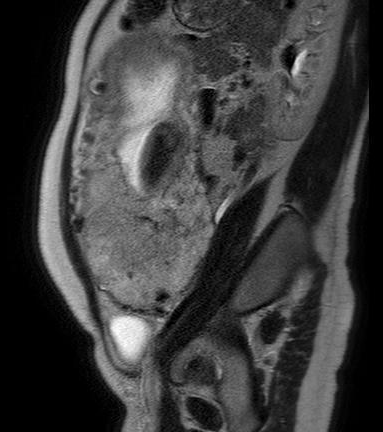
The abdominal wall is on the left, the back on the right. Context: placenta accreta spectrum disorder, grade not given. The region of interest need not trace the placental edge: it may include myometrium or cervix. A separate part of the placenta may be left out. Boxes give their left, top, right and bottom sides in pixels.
Sagittal MRI of the gravid uterus, single-shot TSE.
Placental region of interest: box left=68, top=139, right=212, bottom=315.
The region fills about 10% of the picture. From top to bottom the region covers roughly 40% of the picture.